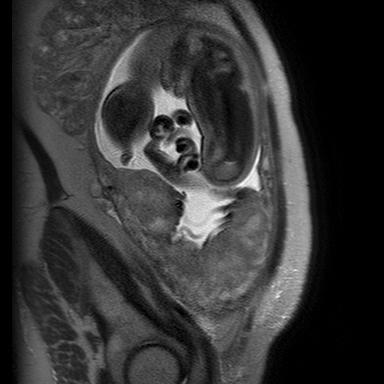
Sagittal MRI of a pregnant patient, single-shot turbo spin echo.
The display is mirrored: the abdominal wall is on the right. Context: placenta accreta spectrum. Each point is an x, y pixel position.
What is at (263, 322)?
Subcutaneous fat.
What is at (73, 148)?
Iliopsoas muscle.
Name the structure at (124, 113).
Fetal limb.
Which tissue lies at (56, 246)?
Gluteal muscle.
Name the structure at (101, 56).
Maternal bowel.